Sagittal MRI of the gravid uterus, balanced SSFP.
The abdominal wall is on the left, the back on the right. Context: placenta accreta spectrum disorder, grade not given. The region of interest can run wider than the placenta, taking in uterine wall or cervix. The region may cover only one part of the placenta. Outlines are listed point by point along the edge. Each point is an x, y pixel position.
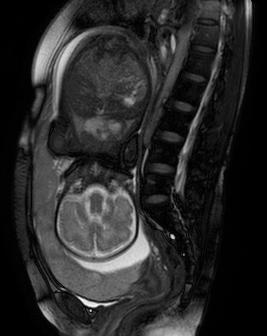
The placental region of interest spans about 60% of the picture's height. It takes up about 7% of the picture's area.
Position of the placental region of interest: outline (49, 92) (52, 112) (46, 127) (45, 149) (50, 157) (54, 177) (53, 237) (61, 254) (75, 266) (101, 274) (132, 268) (153, 254) (164, 267) (166, 276) (166, 282) (159, 293) (142, 296) (128, 293) (111, 301) (93, 302) (63, 287) (47, 269) (32, 229) (31, 157) (32, 130).